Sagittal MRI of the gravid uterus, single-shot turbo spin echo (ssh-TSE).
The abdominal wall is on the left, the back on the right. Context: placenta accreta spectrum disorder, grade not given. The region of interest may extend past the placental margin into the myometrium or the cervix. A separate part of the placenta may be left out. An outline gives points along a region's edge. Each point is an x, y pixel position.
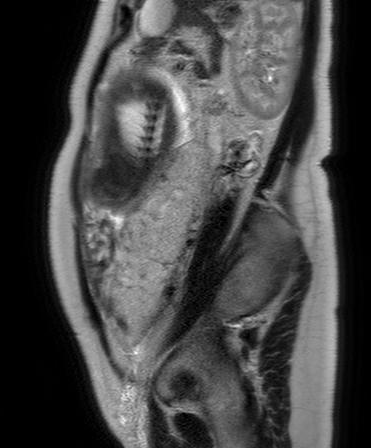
- From top to bottom the region of interest for placenta accreta covers roughly 55% of the picture.
Region of interest for placenta accreta: outline 214,100 224,126 205,214 157,321 137,337 111,318 100,291 113,271 126,223 152,195 172,155 198,133.